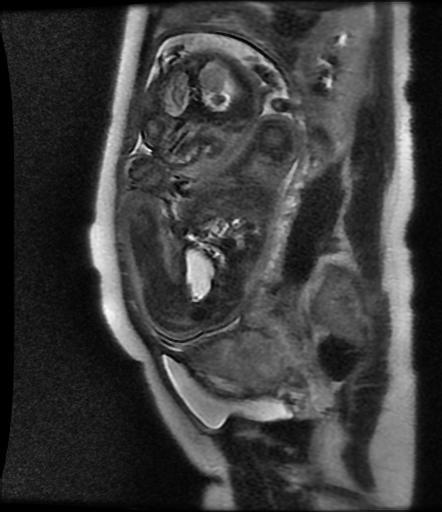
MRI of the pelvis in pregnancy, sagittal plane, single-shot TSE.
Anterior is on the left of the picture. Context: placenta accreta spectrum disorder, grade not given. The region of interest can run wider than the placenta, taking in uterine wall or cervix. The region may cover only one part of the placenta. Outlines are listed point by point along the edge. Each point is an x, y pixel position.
Placenta accreta region of interest: outline 271,267 281,267 300,373 278,391 229,397 200,382 185,359 236,328.
From top to bottom the region covers roughly 25% of the picture.